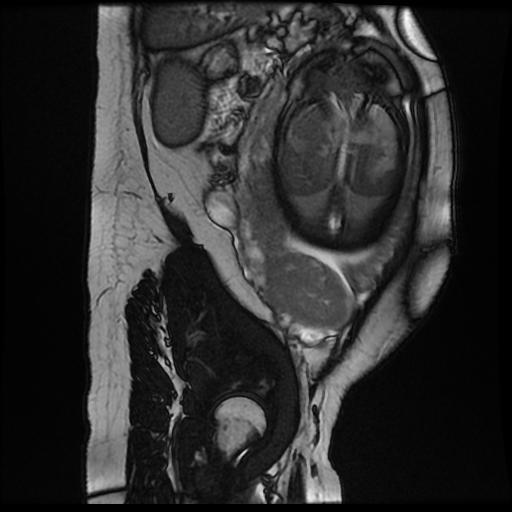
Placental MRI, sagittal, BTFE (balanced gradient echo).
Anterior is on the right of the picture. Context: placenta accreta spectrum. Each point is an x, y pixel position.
Maternal liver: (160, 32).
Fetal brain: (315, 88), (324, 137) and (310, 205).
Maternal kidney: (179, 106).
Placenta: (266, 218).
Subcutaneous fat: (114, 232) and (112, 415).